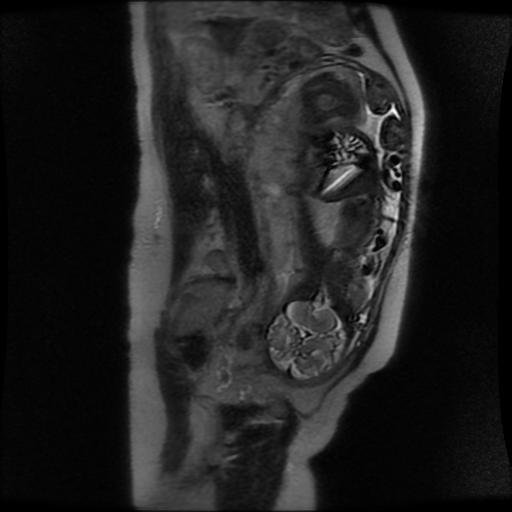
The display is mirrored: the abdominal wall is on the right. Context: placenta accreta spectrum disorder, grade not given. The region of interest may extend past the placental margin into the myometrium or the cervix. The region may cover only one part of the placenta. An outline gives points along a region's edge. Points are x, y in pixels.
MRI of the pelvis in pregnancy, sagittal plane, single-shot fast spin echo.
Measurements: From top to bottom the placenta accreta region of interest covers roughly 50% of the picture. At its thickest the region measures about 20% of its long extent.
Placenta accreta region of interest: outline 299,74 276,92 254,125 250,177 264,238 264,321 297,268 294,161.